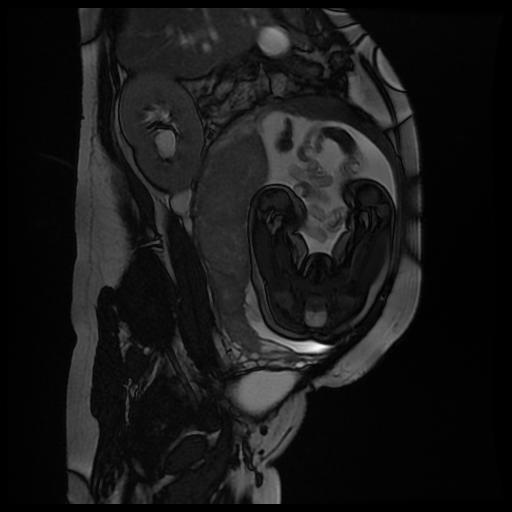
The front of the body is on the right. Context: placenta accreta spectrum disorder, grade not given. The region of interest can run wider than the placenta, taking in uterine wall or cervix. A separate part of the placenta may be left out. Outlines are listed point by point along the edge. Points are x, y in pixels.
Placental MRI, sagittal, two sequences at about the same level.
Image 1, balanced steady-state free precession: placenta accreta region of interest, outline 250,112 232,122 205,149 192,208 193,238 215,324 237,358 248,369 288,370 301,356 265,343 243,307 249,271 244,212 267,169.
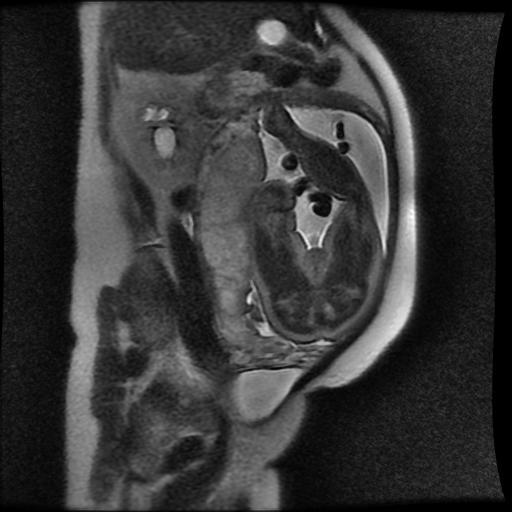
Image 2, single-shot fast spin echo: region of interest, outline 240,111 217,129 202,152 194,246 216,336 231,365 295,364 307,352 282,346 278,337 258,335 245,312 243,207 263,168 263,143 255,125.